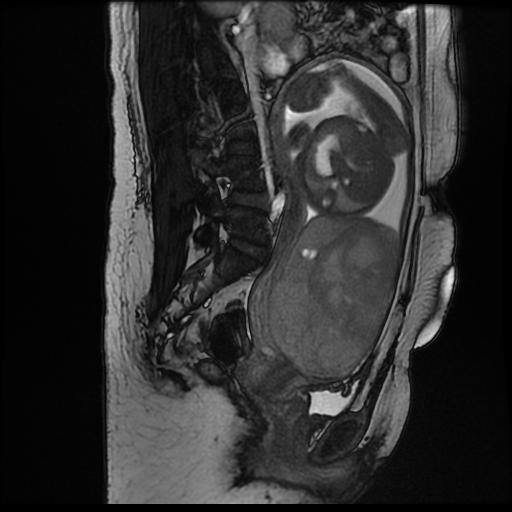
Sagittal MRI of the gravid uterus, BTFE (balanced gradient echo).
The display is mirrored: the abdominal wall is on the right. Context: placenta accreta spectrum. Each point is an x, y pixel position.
{"paraspinal muscle": "(172, 89) and (171, 252)", "fetal limb": "(303, 92)", "maternal vertebral body": "(240, 160)", "placenta": "(319, 290)", "rectum or sigmoid colon": "(219, 340)", "subcutaneous fat": "(158, 440)"}